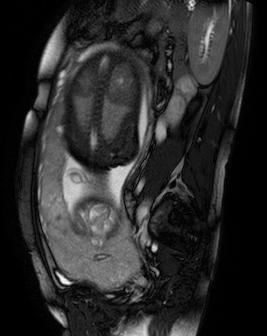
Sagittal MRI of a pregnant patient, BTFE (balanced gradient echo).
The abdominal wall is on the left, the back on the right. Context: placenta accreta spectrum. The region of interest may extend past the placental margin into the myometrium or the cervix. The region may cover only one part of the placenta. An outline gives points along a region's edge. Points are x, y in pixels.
Position of the placental region of interest: outline 64,79 60,125 64,207 71,226 94,243 103,243 111,236 125,207 134,224 141,267 135,283 122,290 105,292 64,273 40,226 35,202 40,142 50,101.
From top to bottom the region covers roughly 65% of the picture.